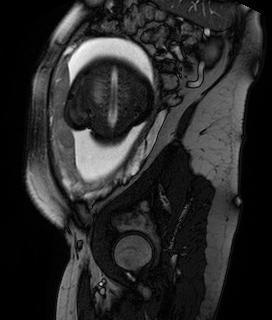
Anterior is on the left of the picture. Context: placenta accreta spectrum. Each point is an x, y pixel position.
Sagittal MRI of a pregnant patient, balanced steady-state free precession.
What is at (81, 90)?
Fetal trunk.
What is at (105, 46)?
Amniotic fluid.
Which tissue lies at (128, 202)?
Iliopsoas muscle.
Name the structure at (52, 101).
Placenta.
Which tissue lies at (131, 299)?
Hip or thigh muscle.